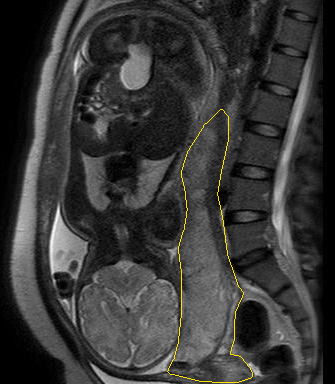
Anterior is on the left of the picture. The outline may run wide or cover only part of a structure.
Sagittal MRI of a pregnant patient, single-shot fast spin echo, with an outline drawn in.
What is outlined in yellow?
The placental region of interest. It is at most about 20% as thick as it is long.